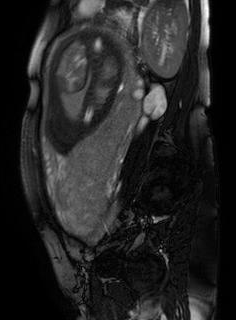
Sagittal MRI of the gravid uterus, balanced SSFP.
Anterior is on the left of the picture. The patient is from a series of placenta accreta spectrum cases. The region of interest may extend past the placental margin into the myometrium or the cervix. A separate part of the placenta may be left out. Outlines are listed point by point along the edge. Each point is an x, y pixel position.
Placenta accreta region of interest: outline (131, 57) (143, 81) (141, 117) (123, 163) (114, 223) (101, 242) (91, 245) (69, 234) (55, 216) (42, 168) (41, 137) (44, 135) (53, 158) (59, 160) (97, 132) (126, 86) (127, 61).
From top to bottom the region covers roughly 60% of the picture. It is at most about 35% as thick as it is long.